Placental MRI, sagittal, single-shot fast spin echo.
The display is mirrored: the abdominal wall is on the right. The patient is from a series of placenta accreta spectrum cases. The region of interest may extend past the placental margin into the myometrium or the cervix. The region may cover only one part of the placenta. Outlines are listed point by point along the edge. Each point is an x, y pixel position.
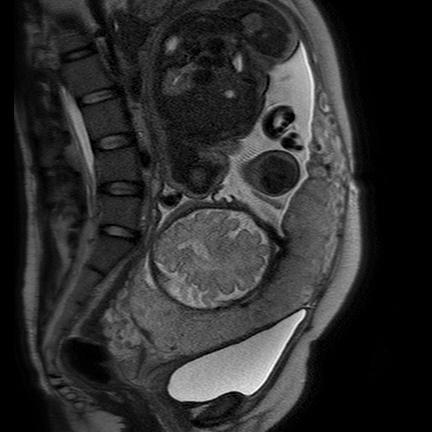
- The placenta accreta region of interest fills about 9% of the picture.
Placenta accreta region of interest: outline 318,148 310,162 311,176 283,218 290,220 287,258 257,298 227,313 180,311 143,287 144,251 105,321 114,354 126,354 118,368 127,380 159,382 177,364 279,322 324,284 341,201.